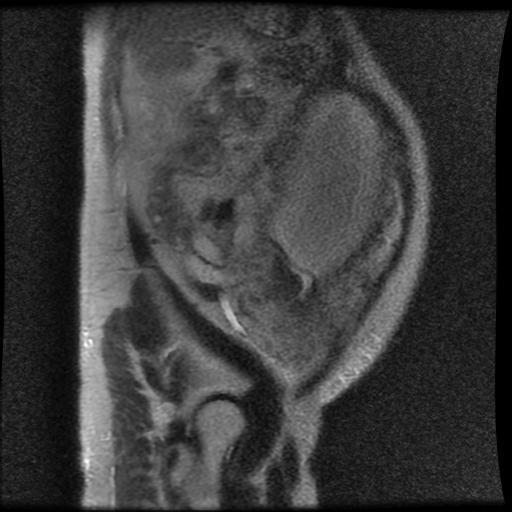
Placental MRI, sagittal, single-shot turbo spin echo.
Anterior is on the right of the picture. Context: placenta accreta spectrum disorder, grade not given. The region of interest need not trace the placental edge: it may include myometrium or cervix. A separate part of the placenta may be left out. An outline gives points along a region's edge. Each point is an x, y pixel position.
The region of interest for placenta accreta fills about 4% of the picture.
Region of interest for placenta accreta: outline 249,218 239,233 235,304 244,333 263,352 293,368 320,357 347,327 377,272 380,247 305,305 288,308 276,303 266,255.